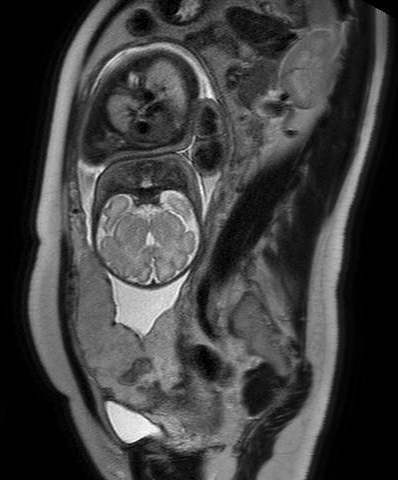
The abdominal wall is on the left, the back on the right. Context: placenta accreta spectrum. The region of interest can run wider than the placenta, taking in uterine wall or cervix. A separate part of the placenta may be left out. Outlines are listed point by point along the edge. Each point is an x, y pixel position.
MRI of the pelvis in pregnancy, sagittal plane, single-shot turbo spin echo.
Region of interest for placenta accreta: outline 81,250 95,259 110,288 113,323 130,331 140,346 159,316 186,305 175,342 189,376 213,396 215,431 197,434 170,413 137,410 99,386 81,356 68,306 71,258.
The region spans about 40% of the picture's height.